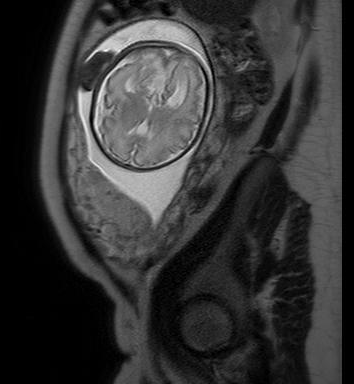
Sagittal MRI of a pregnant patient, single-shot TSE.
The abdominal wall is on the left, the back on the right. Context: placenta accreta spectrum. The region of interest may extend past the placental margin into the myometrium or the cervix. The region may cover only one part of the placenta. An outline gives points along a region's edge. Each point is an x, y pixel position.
Region of interest for placenta accreta: outline 89,161 118,194 151,215 159,239 158,254 149,263 114,261 89,234 67,188 70,171.
The region is at most about 50% as thick as it is long. It spans about 25% of the picture's height.